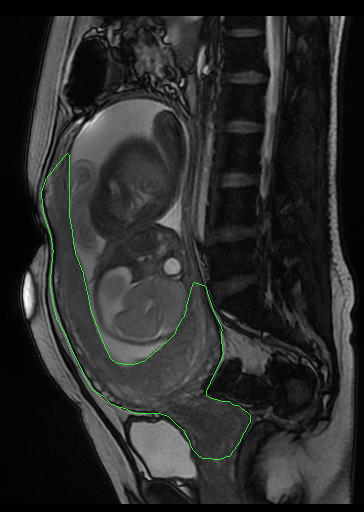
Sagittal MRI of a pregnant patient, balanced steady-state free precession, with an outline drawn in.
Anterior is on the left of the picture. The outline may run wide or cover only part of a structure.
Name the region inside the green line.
The placental region of interest. From top to bottom the region covers roughly 60% of the picture.